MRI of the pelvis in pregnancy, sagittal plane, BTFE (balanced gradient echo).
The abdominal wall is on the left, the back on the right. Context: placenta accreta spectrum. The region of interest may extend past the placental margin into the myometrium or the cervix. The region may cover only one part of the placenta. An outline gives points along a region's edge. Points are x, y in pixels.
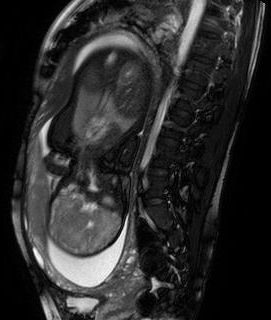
Position of the placenta accreta region of interest: outline 38,136 41,161 48,184 45,243 51,266 63,279 83,287 84,291 77,292 62,286 46,274 33,254 25,223 24,195 29,152.
The region fills about 3% of the picture.